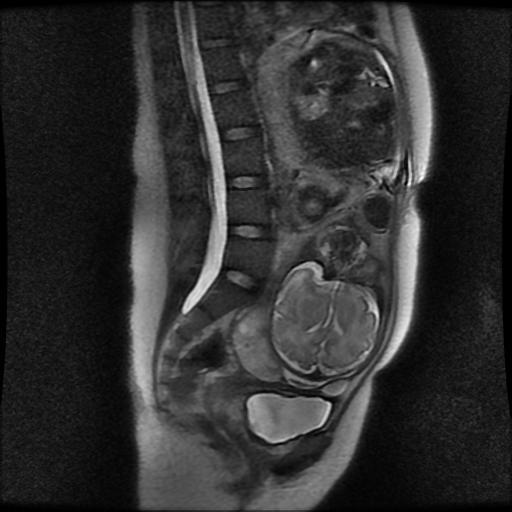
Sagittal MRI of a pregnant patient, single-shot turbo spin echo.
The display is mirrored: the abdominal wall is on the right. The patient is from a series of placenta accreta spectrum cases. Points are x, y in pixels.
Position of the fetal trunk: (356, 147).
Position of the placenta: (287, 155).
Position of the fetal brain: (314, 310).
Position of the rectum or sigmoid colon: (212, 355).
Position of the maternal bladder: (294, 416).
Position of the subcutaneous fat: (186, 477).